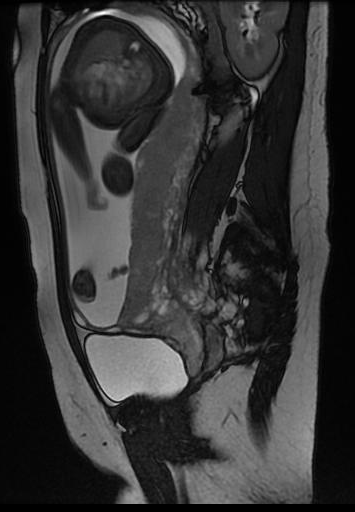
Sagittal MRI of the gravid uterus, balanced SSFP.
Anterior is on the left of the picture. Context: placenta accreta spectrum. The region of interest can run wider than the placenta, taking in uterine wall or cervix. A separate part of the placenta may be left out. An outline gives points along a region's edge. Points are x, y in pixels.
The region of interest for placenta accreta spans about 50% of the picture's height. It takes up about 7% of the picture's area.
{"region of interest for placenta accreta": "outline 183,73 192,95 204,99 204,139 166,272 174,295 192,311 151,333 127,332 120,321 128,291 137,159 158,128"}